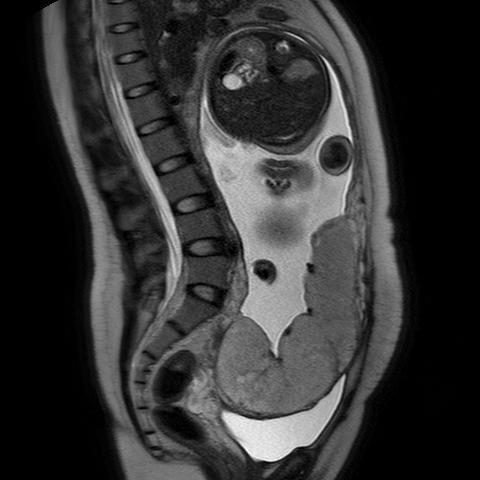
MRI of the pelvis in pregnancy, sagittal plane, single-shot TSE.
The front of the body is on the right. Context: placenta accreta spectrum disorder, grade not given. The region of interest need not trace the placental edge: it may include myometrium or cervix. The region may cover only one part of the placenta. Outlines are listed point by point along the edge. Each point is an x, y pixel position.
Position of the placental region of interest: outline (356, 216) (334, 218) (314, 235) (315, 269) (305, 294) (312, 314) (300, 315) (283, 334) (279, 358) (270, 353) (261, 328) (240, 314) (223, 314) (213, 325) (204, 368) (209, 391) (226, 409) (252, 417) (306, 409) (348, 366) (364, 337) (370, 306) (366, 232).
The region takes up about 8% of the picture's area. It spans about 40% of the picture's height.